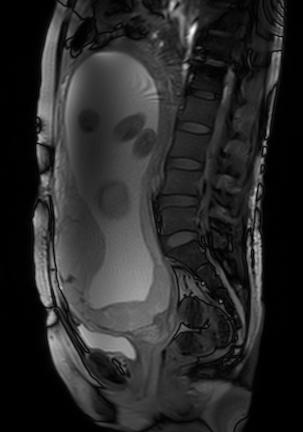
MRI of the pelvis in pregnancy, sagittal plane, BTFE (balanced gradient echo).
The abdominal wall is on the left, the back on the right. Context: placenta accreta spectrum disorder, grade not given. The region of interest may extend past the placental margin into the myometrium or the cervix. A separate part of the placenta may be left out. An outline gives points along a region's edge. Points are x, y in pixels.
From top to bottom the region of interest for placenta accreta covers roughly 40% of the picture.
Region of interest for placenta accreta: outline 64,170 70,171 77,196 102,233 103,252 84,288 84,302 92,308 146,300 155,268 153,254 143,237 142,196 150,209 158,241 173,269 177,286 175,323 168,337 157,345 137,346 115,331 101,329 86,321 69,301 54,256 55,202 59,177.